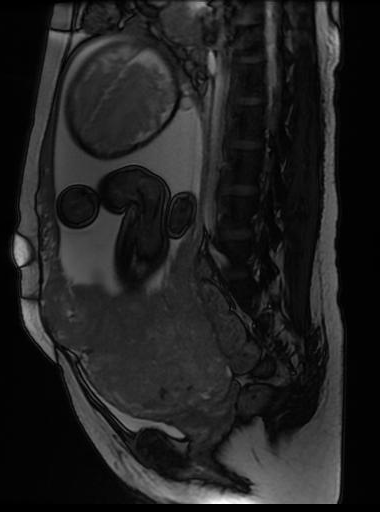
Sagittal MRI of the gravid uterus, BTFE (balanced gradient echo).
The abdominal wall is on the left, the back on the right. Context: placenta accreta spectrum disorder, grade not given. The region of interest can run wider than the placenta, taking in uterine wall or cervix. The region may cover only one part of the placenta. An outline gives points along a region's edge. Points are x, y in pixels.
Position of the region of interest for placenta accreta: outline (202, 204) (201, 236) (186, 274) (208, 347) (235, 380) (235, 408) (226, 421) (200, 428) (133, 413) (109, 400) (55, 342) (40, 316) (40, 301) (41, 263) (58, 238) (67, 282) (71, 278) (117, 302) (162, 289) (169, 256) (193, 233).
Measurements: The region spans about 45% of the picture's height.